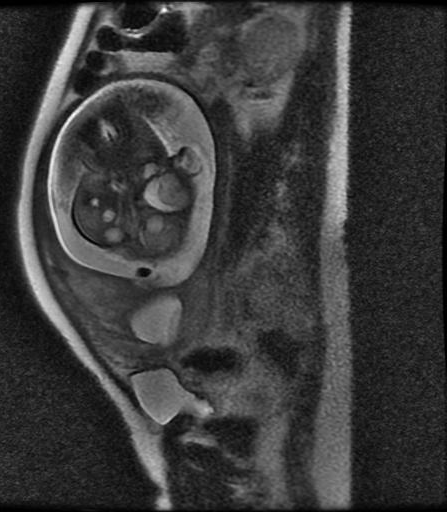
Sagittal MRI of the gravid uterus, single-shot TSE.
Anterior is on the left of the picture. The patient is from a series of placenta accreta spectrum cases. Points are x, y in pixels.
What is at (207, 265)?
Myometrium.
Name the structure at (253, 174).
Iliopsoas muscle.
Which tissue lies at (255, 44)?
Maternal kidney.